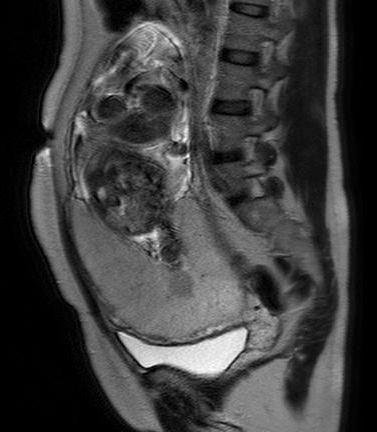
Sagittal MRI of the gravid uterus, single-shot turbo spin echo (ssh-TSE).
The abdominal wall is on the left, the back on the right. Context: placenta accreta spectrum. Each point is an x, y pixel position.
Maternal vertebral body: (251, 80).
Placenta: (224, 298) and (153, 305).
Gluteal muscle: (317, 326) and (297, 386).